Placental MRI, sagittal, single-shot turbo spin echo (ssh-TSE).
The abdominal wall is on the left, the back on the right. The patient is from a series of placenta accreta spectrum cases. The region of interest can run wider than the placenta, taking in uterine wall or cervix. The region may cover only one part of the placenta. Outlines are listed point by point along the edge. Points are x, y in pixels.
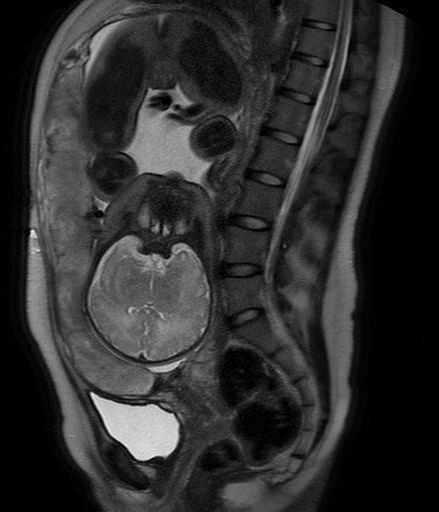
At its thickest the placenta accreta region of interest measures about 15% of its long extent.
Position of the placenta accreta region of interest: outline 81,45 84,55 77,69 76,110 89,193 91,244 83,287 84,317 93,339 112,356 137,368 166,375 178,372 206,384 225,403 229,417 211,438 197,440 175,406 99,392 70,360 36,181 41,127 56,73 63,54.